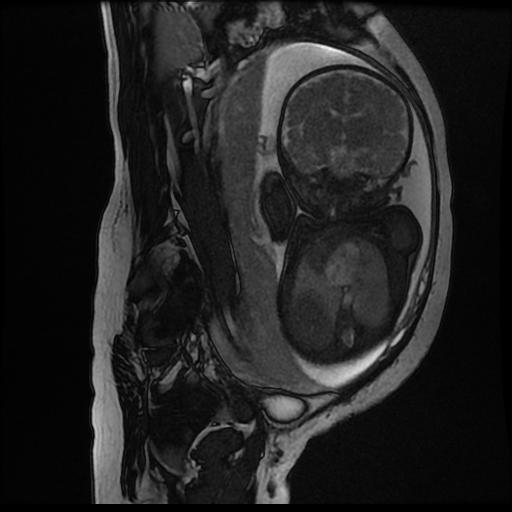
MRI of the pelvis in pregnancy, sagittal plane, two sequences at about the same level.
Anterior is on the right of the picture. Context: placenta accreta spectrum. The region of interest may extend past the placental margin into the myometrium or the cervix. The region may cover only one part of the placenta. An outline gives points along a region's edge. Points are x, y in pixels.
Image 1, BTFE (balanced gradient echo): placenta accreta region of interest, outline 259,50 243,57 227,76 213,102 211,127 212,177 230,231 239,278 238,304 245,313 244,370 253,380 306,396 336,392 308,378 286,347 276,325 274,270 265,251 251,239 250,190 266,56.
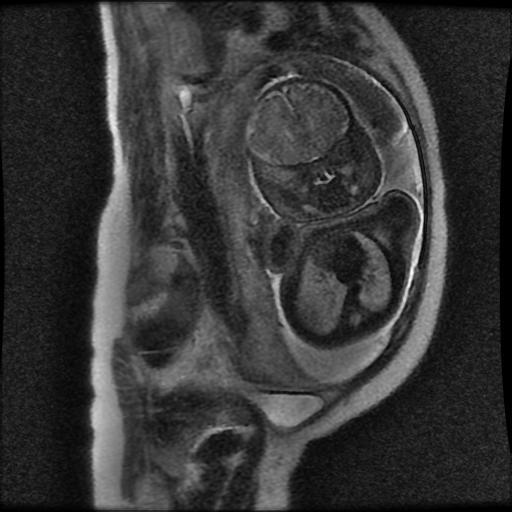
Image 2, single-shot turbo spin echo (ssh-TSE): region of interest, outline 253,68 226,92 210,122 213,172 239,308 236,349 240,375 267,388 323,388 292,362 276,332 269,287 254,258 246,228 246,183 236,145 244,107 261,72.